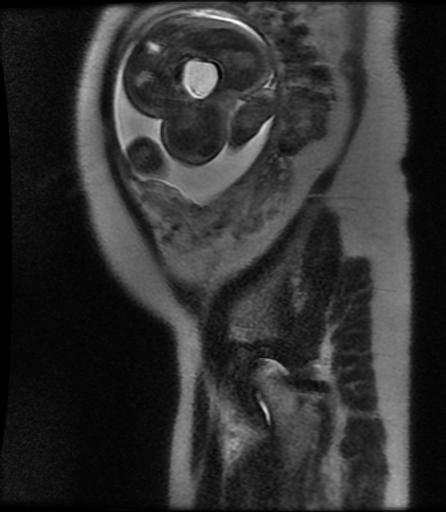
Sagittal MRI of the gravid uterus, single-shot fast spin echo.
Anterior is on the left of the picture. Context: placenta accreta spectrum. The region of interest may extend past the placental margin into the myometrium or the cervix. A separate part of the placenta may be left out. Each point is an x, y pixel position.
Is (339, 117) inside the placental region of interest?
No, it lies outside the region.
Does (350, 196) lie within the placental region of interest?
No, it is outside.
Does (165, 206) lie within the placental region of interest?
Yes, it lies within the region.